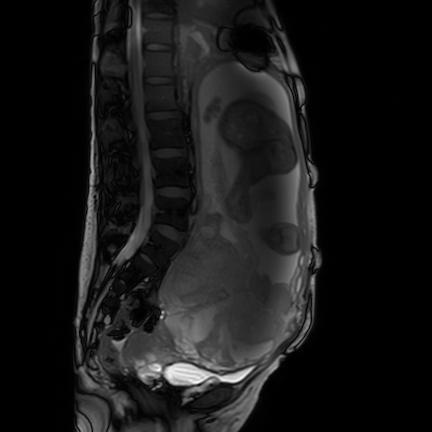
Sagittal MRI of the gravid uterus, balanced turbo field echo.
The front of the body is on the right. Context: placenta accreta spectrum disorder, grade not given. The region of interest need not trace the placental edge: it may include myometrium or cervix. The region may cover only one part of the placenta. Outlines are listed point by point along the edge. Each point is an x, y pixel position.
Position of the placental region of interest: outline (210, 194) (201, 195) (189, 241) (160, 282) (161, 321) (149, 333) (136, 330) (124, 347) (127, 363) (147, 380) (175, 361) (219, 374) (266, 361) (301, 320) (305, 306) (299, 295) (258, 277) (243, 260) (239, 243) (220, 235) (218, 209) (206, 209).
From top to bottom the region covers roughly 45% of the picture.